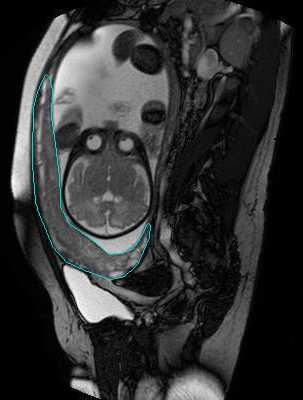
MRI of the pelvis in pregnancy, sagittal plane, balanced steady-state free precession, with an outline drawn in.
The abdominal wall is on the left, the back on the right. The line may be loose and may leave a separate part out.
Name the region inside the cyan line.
The region of interest for placenta accreta. It is at most about 15% as thick as it is long.